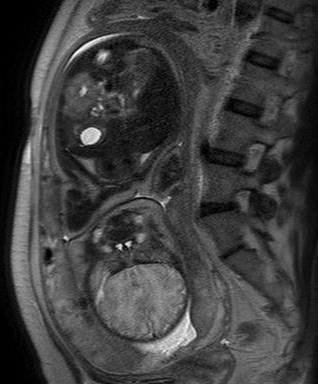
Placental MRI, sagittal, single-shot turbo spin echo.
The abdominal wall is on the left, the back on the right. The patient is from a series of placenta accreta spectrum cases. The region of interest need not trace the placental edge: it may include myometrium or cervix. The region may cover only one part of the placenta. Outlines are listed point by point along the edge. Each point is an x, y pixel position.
Position of the placental region of interest: outline 192,175 193,228 229,293 226,331 202,350 221,347 232,353 229,372 217,382 191,374 124,380 96,373 59,332 50,307 53,272 61,246 65,242 72,276 96,321 115,338 149,356 163,359 172,355 197,333 191,320 194,305 192,265 170,208.
From top to bottom the region covers roughly 55% of the picture.